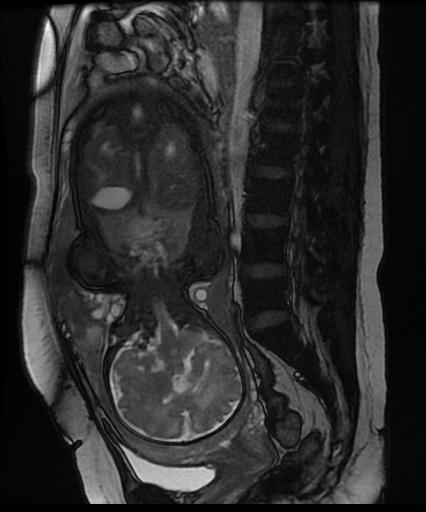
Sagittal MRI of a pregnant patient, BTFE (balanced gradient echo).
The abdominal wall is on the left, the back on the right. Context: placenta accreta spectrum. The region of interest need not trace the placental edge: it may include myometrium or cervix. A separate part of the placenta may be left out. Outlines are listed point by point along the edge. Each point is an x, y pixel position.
Region of interest for placenta accreta: outline 66,191 71,200 73,214 72,233 66,249 66,269 83,303 102,325 104,335 100,366 114,418 135,435 159,445 182,445 200,441 220,434 236,422 246,406 254,383 264,429 271,444 268,457 250,467 229,463 217,457 202,458 184,464 161,464 145,460 115,430 85,375 55,307 47,253.
- The region spans about 55% of the picture's height.